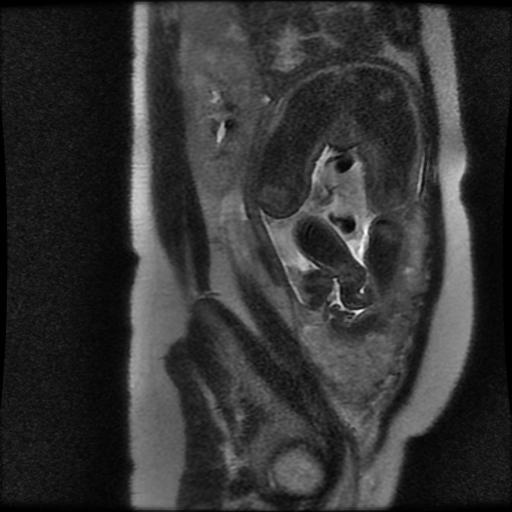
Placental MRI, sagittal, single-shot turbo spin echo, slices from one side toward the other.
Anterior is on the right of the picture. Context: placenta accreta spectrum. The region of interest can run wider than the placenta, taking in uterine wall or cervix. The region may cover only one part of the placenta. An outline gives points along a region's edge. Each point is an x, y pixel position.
Image 1: region of interest for placenta accreta, outline 428,208 409,233 395,304 363,335 334,333 295,301 312,366 345,405 377,395 401,368 423,301.
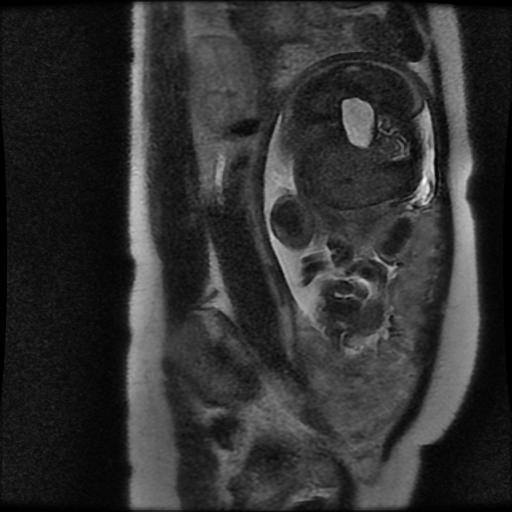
Image 2: region of interest, outline 436,196 408,268 395,285 395,316 378,343 335,353 288,305 293,343 310,402 334,434 367,433 386,423 419,371 440,274 443,233.
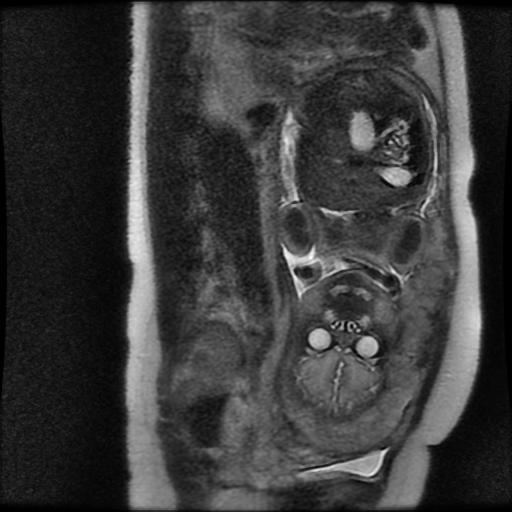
Image 3: region of interest, outline 435,206 427,244 402,297 398,351 379,400 342,422 325,422 298,403 288,391 284,364 280,369 280,397 306,446 330,454 365,449 401,426 442,310 451,253 446,212.
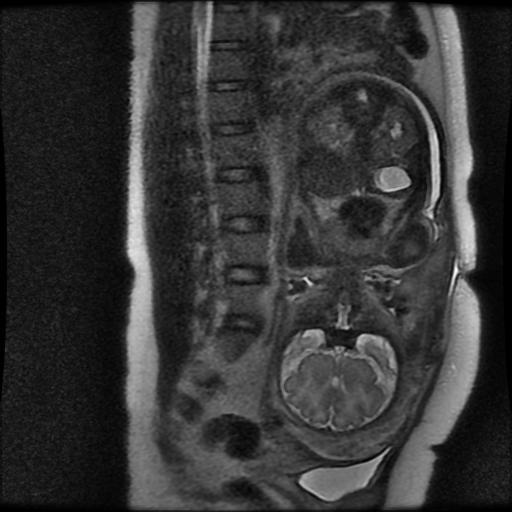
Image 4: region of interest, outline 449,219 439,244 399,275 405,328 396,397 373,424 340,432 297,428 263,398 270,423 305,455 336,464 366,460 394,440 412,411 443,328 456,238.
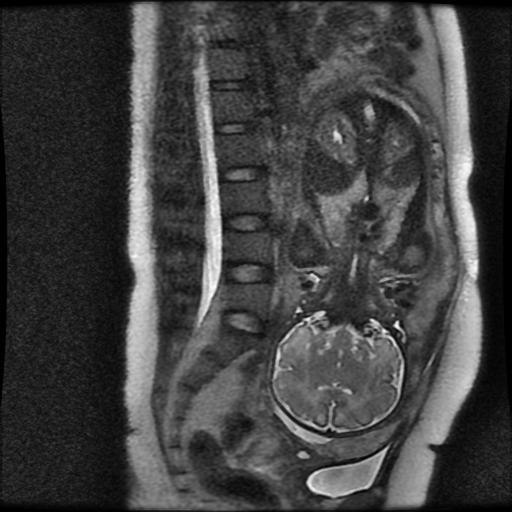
Image 5: region of interest, outline 428,117 431,211 437,262 427,275 394,290 396,314 404,333 406,350 401,403 367,434 342,443 297,441 277,429 257,444 251,462 288,474 315,463 365,459 388,445 403,423 424,370 431,340 448,310 460,265 451,227 440,145.
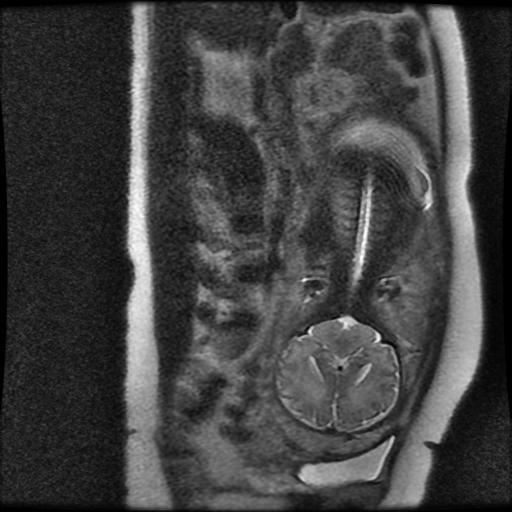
Image 6: region of interest, outline 434,209 424,213 409,249 381,288 382,308 401,349 404,382 398,406 384,427 363,437 336,438 302,429 262,401 263,419 290,453 319,458 349,456 396,430 436,330 444,295 443,249.
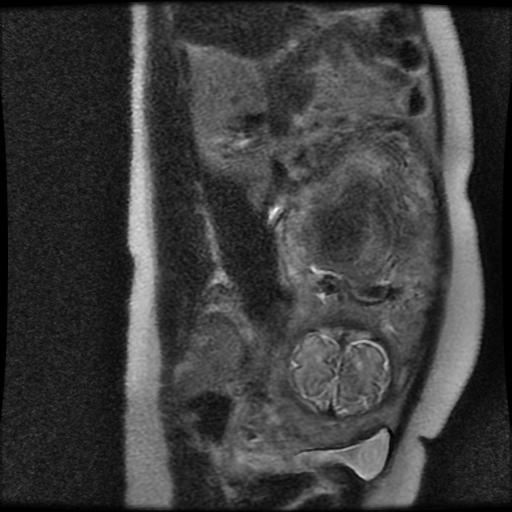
Image 7: region of interest, outline 399,127 383,134 336,134 334,138 381,163 401,221 404,261 394,289 378,307 399,337 399,384 370,414 333,421 303,414 284,382 273,374 273,403 293,432 302,436 350,440 386,422 411,369 431,297 433,215 416,144.
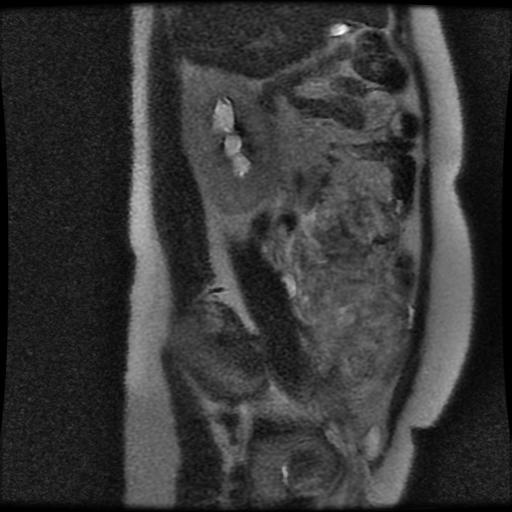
Image 8: region of interest, outline 375,159 350,161 323,179 285,257 306,346 319,374 337,384 371,381 387,370 403,328 403,293 388,258 393,211.
The region is largest on image 8.